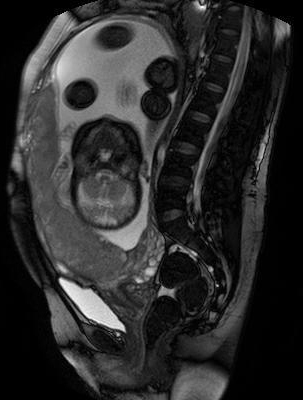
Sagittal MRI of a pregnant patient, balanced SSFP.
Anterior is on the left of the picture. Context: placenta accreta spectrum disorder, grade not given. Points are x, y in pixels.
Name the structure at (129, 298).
Cervix.
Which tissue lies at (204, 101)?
Maternal vertebral body.
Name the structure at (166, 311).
Rectum or sigmoid colon.
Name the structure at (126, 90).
Amniotic fluid.
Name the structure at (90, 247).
Placenta.